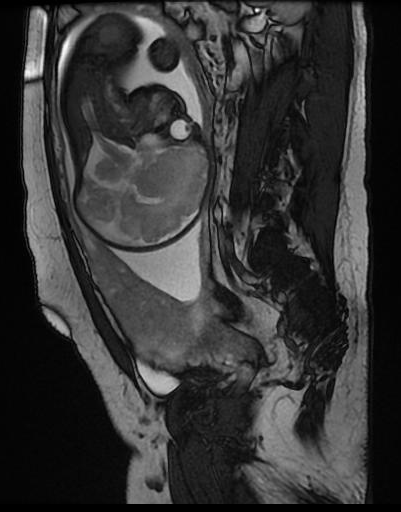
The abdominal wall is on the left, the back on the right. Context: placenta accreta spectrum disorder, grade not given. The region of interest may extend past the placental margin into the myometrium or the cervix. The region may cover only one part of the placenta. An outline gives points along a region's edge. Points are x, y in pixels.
MRI of the pelvis in pregnancy, sagittal plane, balanced turbo field echo.
Placental region of interest: outline (78, 233) (178, 302) (202, 303) (244, 336) (242, 357) (208, 355) (173, 373) (142, 361) (93, 280).
The region is at most about 35% as thick as it is long. It fills about 5% of the picture.